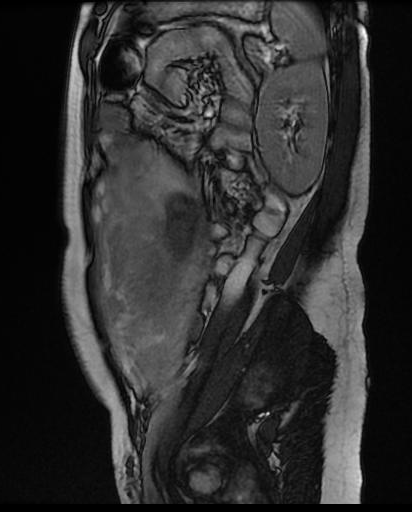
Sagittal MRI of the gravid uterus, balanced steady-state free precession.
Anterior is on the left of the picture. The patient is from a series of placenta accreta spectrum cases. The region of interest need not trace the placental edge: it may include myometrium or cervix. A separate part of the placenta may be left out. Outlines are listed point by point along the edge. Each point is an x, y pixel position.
{"placental region of interest": "outline (143, 145) (146, 199) (164, 248) (176, 261) (202, 255) (170, 372) (160, 372) (106, 324) (99, 295) (93, 202) (109, 173)"}
At its thickest the region measures about 40% of its long extent. From top to bottom the region covers roughly 45% of the picture.